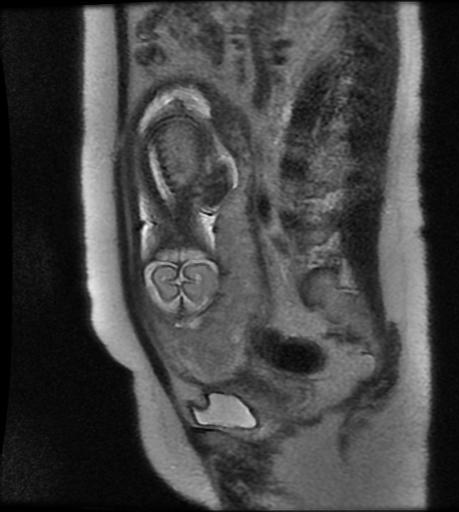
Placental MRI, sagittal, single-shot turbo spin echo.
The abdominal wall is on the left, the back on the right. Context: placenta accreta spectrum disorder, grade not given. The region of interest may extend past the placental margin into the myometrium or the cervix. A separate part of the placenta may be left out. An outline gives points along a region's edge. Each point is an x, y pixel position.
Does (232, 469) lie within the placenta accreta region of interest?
No, it lies outside the region.
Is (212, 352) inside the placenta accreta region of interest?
Yes, it is inside.
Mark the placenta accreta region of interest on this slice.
Placenta accreta region of interest: outline 248,184 268,301 267,317 248,330 254,359 275,374 307,381 311,395 288,415 234,389 187,379 167,362 140,299 168,327 188,333 214,316 225,284 216,221 233,193.